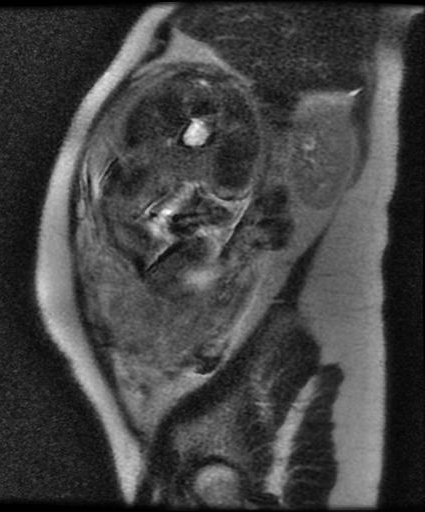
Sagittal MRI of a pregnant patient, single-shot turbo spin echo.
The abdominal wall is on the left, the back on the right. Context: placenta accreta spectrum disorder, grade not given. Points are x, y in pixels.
Fetal trunk: (171, 158).
Subcutaneous fat: (361, 200) and (347, 341).
Placenta: (176, 307).
Gluteal muscle: (296, 358) and (316, 470).
Iliopsoas muscle: (204, 400).